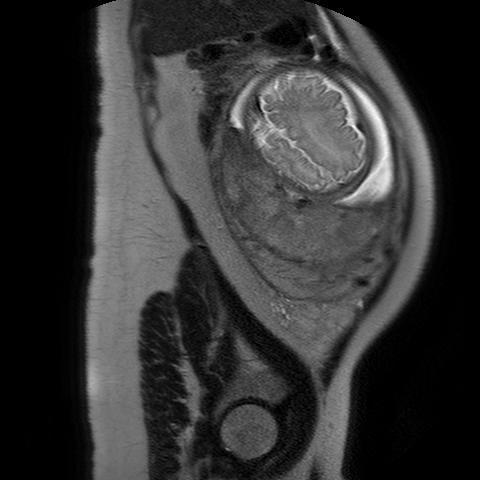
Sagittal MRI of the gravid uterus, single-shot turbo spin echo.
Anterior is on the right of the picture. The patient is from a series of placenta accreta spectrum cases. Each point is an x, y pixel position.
{"maternal bowel": "(286, 36)", "subcutaneous fat": "(134, 173) and (136, 281)", "placenta": "(334, 267)", "femoral head": "(243, 431)"}